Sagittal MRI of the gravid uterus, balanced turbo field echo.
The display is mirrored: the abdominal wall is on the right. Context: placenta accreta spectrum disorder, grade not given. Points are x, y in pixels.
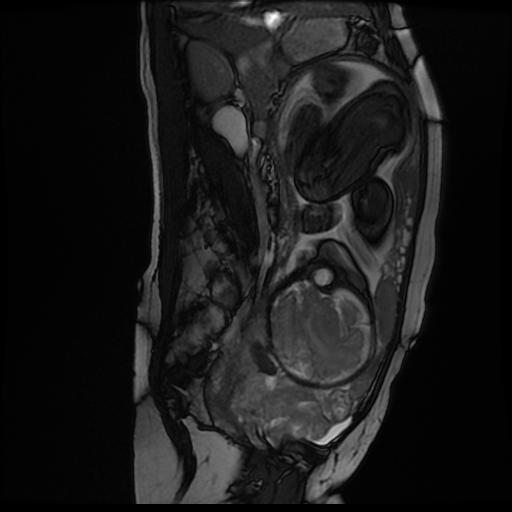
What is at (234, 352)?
Placenta.
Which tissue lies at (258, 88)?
Maternal bowel.
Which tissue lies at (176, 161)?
Paraspinal muscle.
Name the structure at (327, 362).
Fetal brain.
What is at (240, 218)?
Iliopsoas muscle.